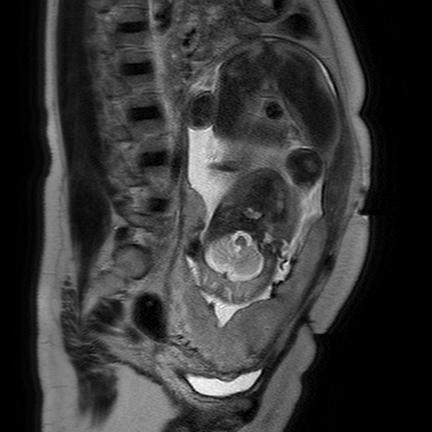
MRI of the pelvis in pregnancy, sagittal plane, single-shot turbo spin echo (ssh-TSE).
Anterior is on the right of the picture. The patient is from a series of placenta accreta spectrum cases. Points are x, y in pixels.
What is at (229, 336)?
Placenta.
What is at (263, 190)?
Fetal trunk.
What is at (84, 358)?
Gluteal muscle.
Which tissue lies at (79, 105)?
Paraspinal muscle.